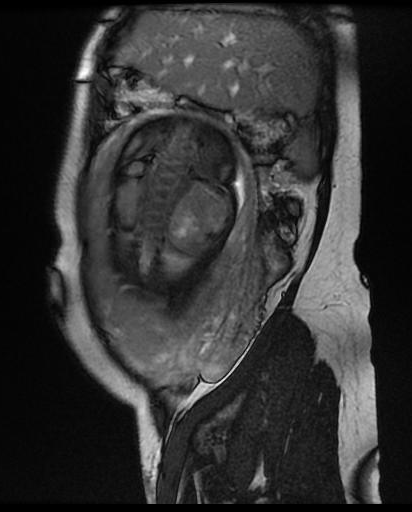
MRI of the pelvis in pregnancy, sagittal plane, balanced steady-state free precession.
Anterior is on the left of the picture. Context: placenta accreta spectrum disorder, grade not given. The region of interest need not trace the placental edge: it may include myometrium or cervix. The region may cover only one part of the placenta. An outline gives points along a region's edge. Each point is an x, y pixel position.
The placental region of interest spans about 45% of the picture's height. It fills about 4% of the picture.
Position of the placental region of interest: outline 114,148 106,177 105,248 114,282 129,303 158,321 182,324 193,314 215,269 241,244 218,276 216,322 208,343 199,355 191,378 176,383 131,362 109,335 95,301 90,268 89,208.